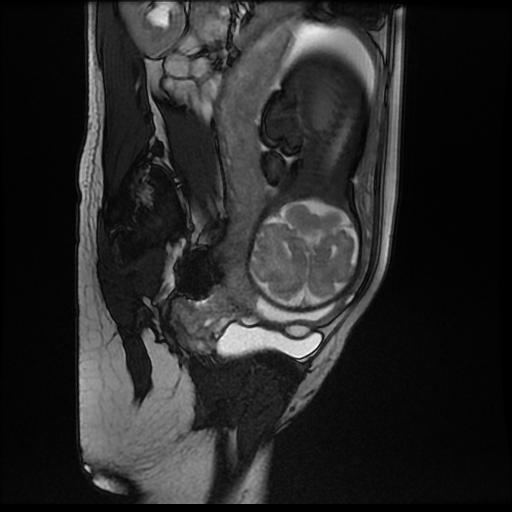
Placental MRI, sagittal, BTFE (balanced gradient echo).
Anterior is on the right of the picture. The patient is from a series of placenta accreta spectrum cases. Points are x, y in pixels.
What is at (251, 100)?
Placenta.
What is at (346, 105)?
Fetal trunk.
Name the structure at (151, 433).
Subcutaneous fat.
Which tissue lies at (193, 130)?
Iliopsoas muscle.
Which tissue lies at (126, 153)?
Paraspinal muscle.